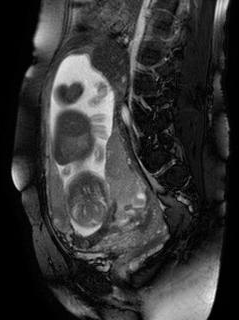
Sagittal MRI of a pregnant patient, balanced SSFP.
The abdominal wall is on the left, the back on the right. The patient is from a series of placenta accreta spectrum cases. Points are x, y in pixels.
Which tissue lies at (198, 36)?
Paraspinal muscle.
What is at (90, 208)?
Fetal brain.
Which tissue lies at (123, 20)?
Maternal bowel.
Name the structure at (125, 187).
Placenta.
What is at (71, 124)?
Fetal trunk.